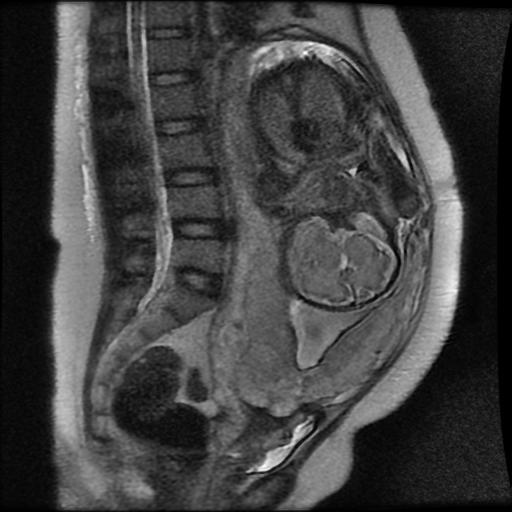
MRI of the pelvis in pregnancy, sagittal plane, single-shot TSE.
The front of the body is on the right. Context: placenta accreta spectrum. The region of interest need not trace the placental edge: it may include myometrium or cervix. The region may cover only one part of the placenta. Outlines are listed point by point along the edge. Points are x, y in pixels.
Position of the region of interest for placenta accreta: outline 236,187 235,270 211,335 225,403 221,435 236,454 256,456 290,442 307,402 339,401 389,359 425,284 427,255 416,229 411,256 389,295 312,368 299,369 276,274 275,239.
From top to bottom the region covers roughly 55% of the picture. It fills about 9% of the picture.